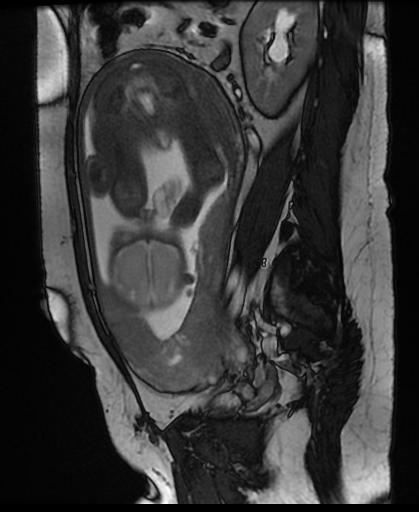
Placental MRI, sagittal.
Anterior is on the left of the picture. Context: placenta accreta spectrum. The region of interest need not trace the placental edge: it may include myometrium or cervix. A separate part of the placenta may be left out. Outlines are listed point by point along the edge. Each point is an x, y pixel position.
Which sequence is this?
BTFE (balanced gradient echo).
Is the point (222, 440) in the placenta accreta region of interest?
No, it is outside.
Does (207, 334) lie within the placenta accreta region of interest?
Yes.
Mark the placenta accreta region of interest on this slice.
Placenta accreta region of interest: outline (233, 193) (224, 279) (225, 310) (235, 336) (231, 360) (219, 377) (193, 393) (156, 389) (133, 374) (119, 350) (102, 312) (94, 277) (117, 292) (158, 339) (168, 341) (178, 333) (196, 298) (200, 233) (207, 215) (220, 197).